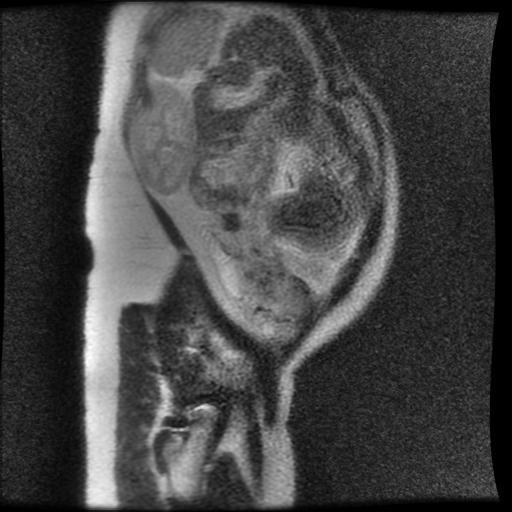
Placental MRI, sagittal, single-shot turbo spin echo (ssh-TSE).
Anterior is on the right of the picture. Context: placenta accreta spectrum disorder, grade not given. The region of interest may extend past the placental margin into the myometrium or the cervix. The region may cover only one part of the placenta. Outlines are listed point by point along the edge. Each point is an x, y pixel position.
- The region of interest for placenta accreta takes up about 3% of the picture's area.
Region of interest for placenta accreta: outline (263, 143) (253, 152) (236, 199) (240, 221) (236, 273) (253, 315) (279, 340) (299, 330) (312, 308) (312, 292) (276, 260) (272, 241) (257, 216) (258, 199) (267, 184).